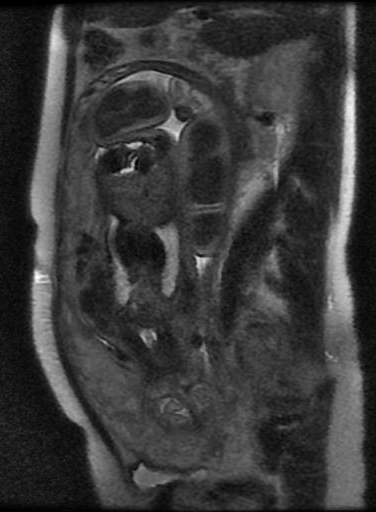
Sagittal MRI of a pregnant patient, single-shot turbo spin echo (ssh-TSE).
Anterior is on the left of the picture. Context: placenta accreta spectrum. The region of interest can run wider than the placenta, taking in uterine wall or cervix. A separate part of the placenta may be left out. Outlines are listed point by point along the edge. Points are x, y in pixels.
The placental region of interest fills about 6% of the picture. It spans about 70% of the picture's height.
Position of the placental region of interest: outline 80,119 91,176 92,223 78,233 73,260 75,322 90,343 125,367 131,377 140,419 148,432 181,436 211,429 228,416 212,449 198,468 191,471 155,470 129,449 82,379 61,331 61,209 67,150.